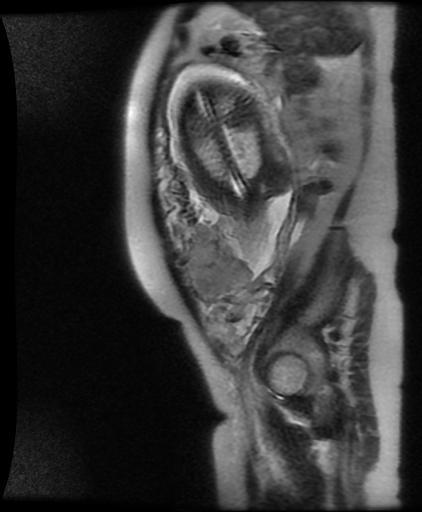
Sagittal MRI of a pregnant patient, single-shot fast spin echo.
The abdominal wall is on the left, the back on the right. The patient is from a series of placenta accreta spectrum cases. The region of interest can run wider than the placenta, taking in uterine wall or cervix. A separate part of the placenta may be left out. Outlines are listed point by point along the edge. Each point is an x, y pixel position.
- The region of interest for placenta accreta fills about 3% of the picture.
- It is at most about 40% as thick as it is long.
Region of interest for placenta accreta: outline 173,204 207,227 228,254 246,264 253,279 260,277 282,246 286,247 284,273 270,306 245,339 214,331 199,308 176,250 170,219.